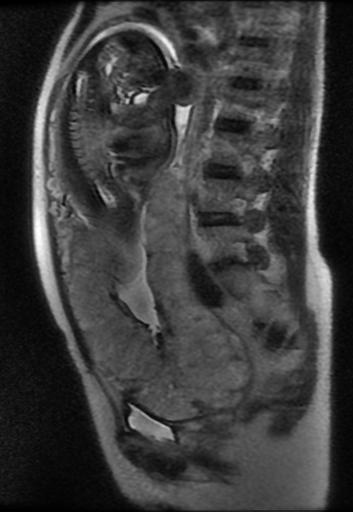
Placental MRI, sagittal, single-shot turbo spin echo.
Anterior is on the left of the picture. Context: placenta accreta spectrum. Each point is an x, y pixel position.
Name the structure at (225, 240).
Maternal vertebral body.
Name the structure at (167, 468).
Pubic bone.
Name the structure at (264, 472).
Subcutaneous fat.
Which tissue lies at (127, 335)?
Placenta.